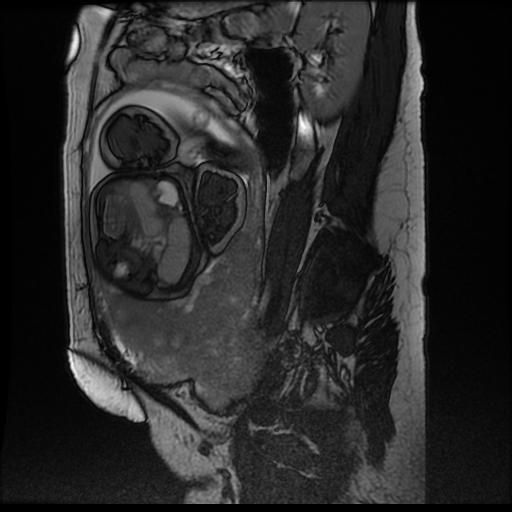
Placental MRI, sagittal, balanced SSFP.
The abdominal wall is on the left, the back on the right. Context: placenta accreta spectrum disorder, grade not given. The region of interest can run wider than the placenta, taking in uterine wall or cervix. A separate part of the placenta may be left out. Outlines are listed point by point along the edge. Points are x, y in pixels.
Position of the placenta accreta region of interest: outline 260,168 265,206 255,328 267,359 253,391 217,408 193,393 189,378 161,383 121,354 104,319 103,289 164,303 189,294 243,230.
Measurements: The region takes up about 7% of the picture's area.